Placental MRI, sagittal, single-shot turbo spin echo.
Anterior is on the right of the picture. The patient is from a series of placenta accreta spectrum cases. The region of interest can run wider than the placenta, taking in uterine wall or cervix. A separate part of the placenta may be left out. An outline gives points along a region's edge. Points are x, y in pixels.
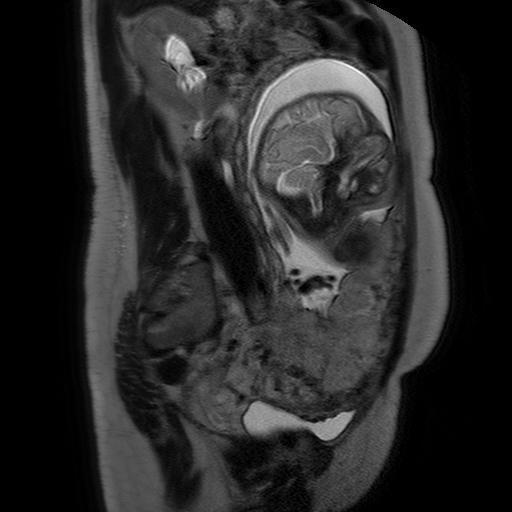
Region of interest for placenta accreta: outline (403, 201) (386, 213) (372, 257) (328, 318) (276, 302) (263, 322) (248, 327) (227, 321) (214, 339) (193, 349) (190, 389) (209, 415) (230, 418) (257, 400) (316, 422) (353, 408) (377, 387) (404, 278).
The region fills about 8% of the picture. It is at most about 35% as thick as it is long.